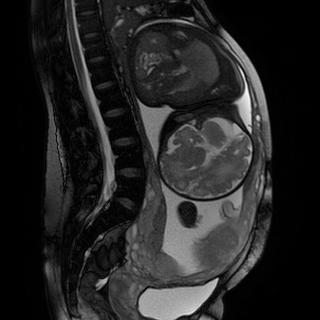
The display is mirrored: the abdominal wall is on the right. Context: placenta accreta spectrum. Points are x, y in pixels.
Placental MRI, sagittal, BTFE (balanced gradient echo).
Fetal trunk: (200, 65).
Maternal vertebral body: (114, 97).
Amniotic fluid: (179, 242).
Maternal bladder: (168, 299).